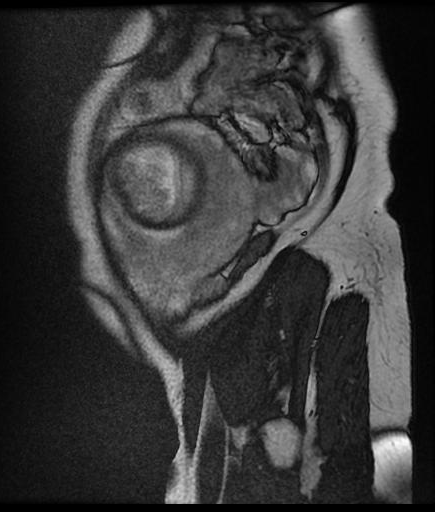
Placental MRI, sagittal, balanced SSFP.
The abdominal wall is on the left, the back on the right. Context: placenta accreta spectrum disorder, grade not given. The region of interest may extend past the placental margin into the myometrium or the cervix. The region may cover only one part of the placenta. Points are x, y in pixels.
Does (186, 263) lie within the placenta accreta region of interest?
Yes.
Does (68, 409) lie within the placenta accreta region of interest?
No, it is outside.